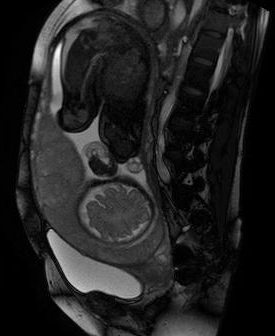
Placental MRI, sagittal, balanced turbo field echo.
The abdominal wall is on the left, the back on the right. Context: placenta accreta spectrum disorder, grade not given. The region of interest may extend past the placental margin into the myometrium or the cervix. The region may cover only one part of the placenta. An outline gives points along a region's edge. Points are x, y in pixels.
- The placenta accreta region of interest spans about 50% of the picture's height.
- It fills about 8% of the picture.
Placenta accreta region of interest: outline (47, 112) (83, 167) (72, 206) (78, 227) (101, 246) (132, 247) (150, 235) (164, 211) (170, 241) (167, 278) (151, 284) (140, 280) (132, 269) (94, 259) (69, 243) (45, 218) (33, 188) (29, 149) (35, 121).